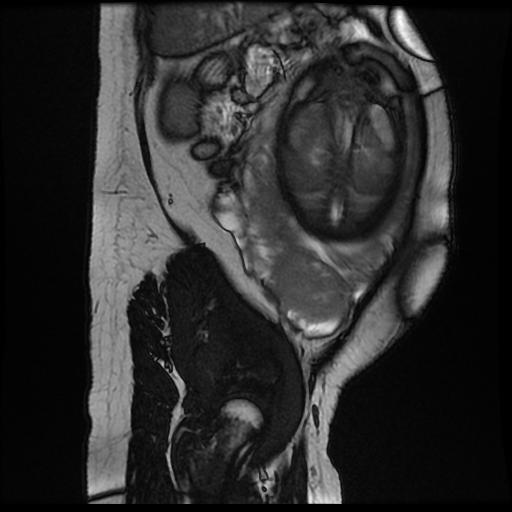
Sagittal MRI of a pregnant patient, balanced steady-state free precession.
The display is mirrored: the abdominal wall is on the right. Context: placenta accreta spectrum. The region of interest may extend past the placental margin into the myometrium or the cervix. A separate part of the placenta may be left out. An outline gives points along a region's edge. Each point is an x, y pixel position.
From top to bottom the placental region of interest covers roughly 50% of the picture. It takes up about 5% of the picture's area.
{"placental region of interest": "outline 287,86 270,96 252,129 237,181 215,189 212,211 239,237 249,266 294,329 305,336 330,335 351,293 340,276 312,255 279,189 272,153"}